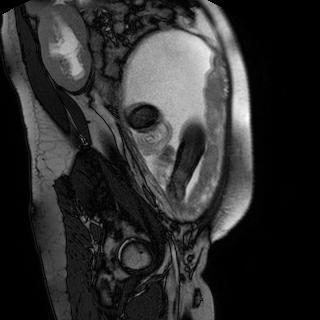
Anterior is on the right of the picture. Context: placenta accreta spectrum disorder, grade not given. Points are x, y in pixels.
MRI of the pelvis in pregnancy, sagittal plane, balanced SSFP.
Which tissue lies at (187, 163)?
Fetal limb.
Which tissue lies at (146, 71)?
Amniotic fluid.
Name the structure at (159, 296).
Hip or thigh muscle.
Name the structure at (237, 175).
Subcutaneous fat.
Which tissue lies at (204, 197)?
Placenta.